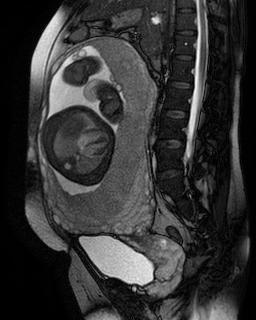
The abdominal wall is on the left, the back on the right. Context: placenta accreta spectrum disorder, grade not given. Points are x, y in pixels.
Sagittal MRI of the gravid uterus, balanced turbo field echo.
{"amniotic fluid": "(60, 95)", "maternal vertebral body": "(166, 129)", "fetal brain": "(65, 145)", "placenta": "(120, 179) and (76, 207)", "maternal bladder": "(116, 259)", "pubic bone": "(122, 298)"}